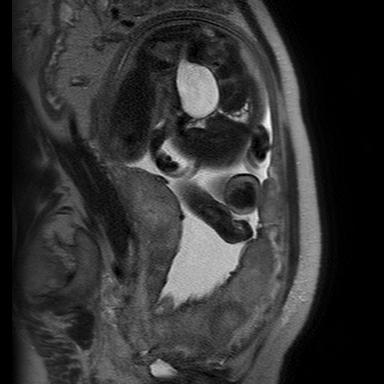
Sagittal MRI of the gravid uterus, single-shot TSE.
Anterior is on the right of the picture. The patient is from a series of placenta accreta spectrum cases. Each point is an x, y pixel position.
Maternal bowel: (83, 30) and (94, 65).
Fetal limb: (222, 139).
Iliopsoas muscle: (76, 158) and (101, 202).
Amniotic fluid: (205, 259).
Placenta: (206, 347).
Gluteal muscle: (53, 351).